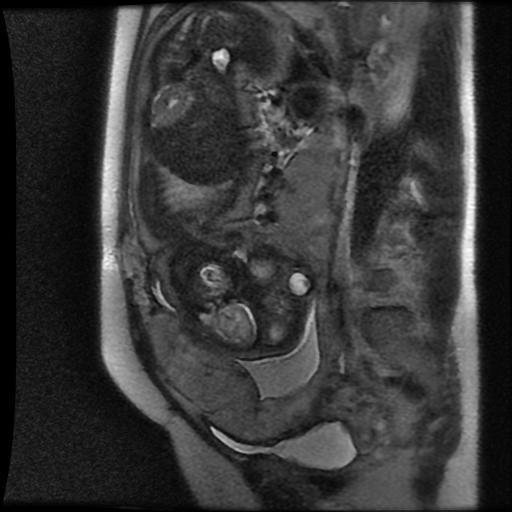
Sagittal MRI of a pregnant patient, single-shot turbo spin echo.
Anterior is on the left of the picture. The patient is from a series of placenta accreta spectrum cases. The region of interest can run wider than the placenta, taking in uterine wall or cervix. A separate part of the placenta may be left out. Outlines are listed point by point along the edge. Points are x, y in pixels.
From top to bottom the region of interest for placenta accreta covers roughly 65% of the picture. It fills about 8% of the picture.
Region of interest for placenta accreta: outline (327, 123) (342, 131) (348, 170) (330, 269) (338, 326) (337, 373) (318, 419) (275, 443) (238, 441) (209, 423) (166, 380) (148, 344) (145, 320) (154, 314) (176, 314) (179, 331) (233, 360) (254, 380) (258, 395) (265, 400) (292, 394) (307, 383) (319, 366) (318, 295) (306, 265) (276, 235) (273, 203) (291, 155).